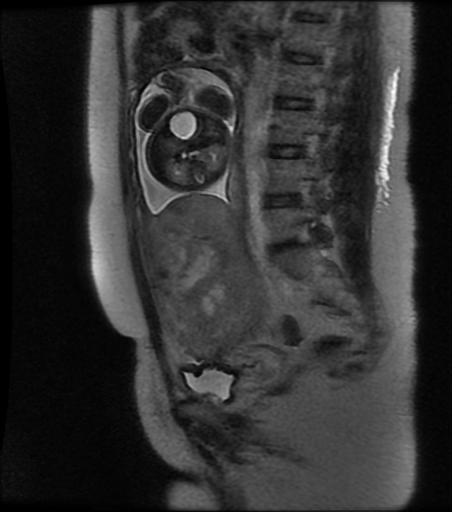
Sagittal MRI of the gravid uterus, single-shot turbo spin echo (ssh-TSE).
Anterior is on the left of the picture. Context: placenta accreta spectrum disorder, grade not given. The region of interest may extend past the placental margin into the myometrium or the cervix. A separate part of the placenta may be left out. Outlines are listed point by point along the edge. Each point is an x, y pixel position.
Position of the region of interest for placenta accreta: outline (241, 176) (267, 288) (264, 307) (240, 341) (215, 358) (195, 358) (177, 340) (153, 286) (144, 205) (155, 216) (173, 199) (207, 195) (230, 209).
From top to bottom the region covers roughly 35% of the picture.